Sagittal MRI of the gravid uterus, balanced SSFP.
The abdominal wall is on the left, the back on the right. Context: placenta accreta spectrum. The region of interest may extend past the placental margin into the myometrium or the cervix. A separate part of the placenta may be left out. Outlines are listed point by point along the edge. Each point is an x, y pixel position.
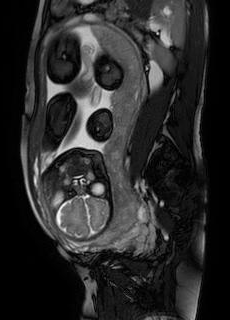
- The placenta accreta region of interest is at most about 15% as thick as it is long.
- It spans about 70% of the picture's height.
Placenta accreta region of interest: outline (92, 21) (105, 21) (122, 29) (139, 46) (147, 86) (129, 135) (125, 164) (132, 188) (147, 205) (146, 222) (136, 238) (99, 248) (89, 248) (111, 226) (116, 211) (107, 150) (115, 127) (114, 97) (123, 87) (127, 70) (91, 30).